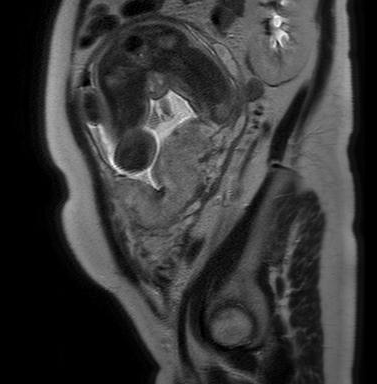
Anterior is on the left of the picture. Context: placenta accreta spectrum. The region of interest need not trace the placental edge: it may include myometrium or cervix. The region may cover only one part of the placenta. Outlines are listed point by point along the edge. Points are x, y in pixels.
Sagittal MRI of the gravid uterus, single-shot turbo spin echo (ssh-TSE).
{"placental region of interest": "outline (190, 120) (226, 128) (235, 137) (183, 241) (177, 265) (165, 280) (154, 282) (132, 265) (115, 228) (102, 168) (160, 191) (155, 169) (160, 151) (168, 134)"}
From top to bottom the region covers roughly 40% of the picture. It fills about 8% of the picture.